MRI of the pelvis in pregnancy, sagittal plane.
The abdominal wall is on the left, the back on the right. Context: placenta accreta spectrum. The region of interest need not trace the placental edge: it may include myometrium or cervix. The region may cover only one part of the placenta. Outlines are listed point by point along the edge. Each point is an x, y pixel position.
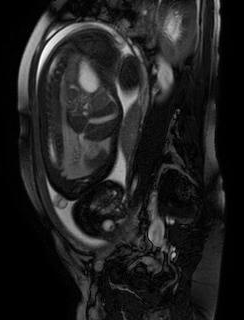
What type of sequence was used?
Balanced SSFP.
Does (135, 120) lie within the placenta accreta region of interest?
Yes.
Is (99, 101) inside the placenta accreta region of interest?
No, it is outside.
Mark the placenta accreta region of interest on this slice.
Placenta accreta region of interest: outline (148, 93) (149, 95) (143, 124) (136, 145) (133, 164) (129, 166) (122, 150) (124, 125) (127, 116) (135, 104) (140, 98).